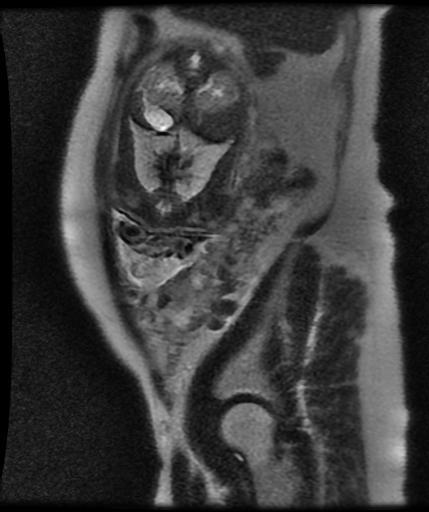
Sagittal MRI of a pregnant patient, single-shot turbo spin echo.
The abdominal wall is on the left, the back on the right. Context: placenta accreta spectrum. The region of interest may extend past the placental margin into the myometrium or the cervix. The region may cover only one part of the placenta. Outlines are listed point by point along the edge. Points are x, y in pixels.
- The placental region of interest spans about 20% of the picture's height.
- It is at most about 35% as thick as it is long.
Position of the placental region of interest: outline 246,219 252,227 232,276 202,317 178,328 137,300 212,253.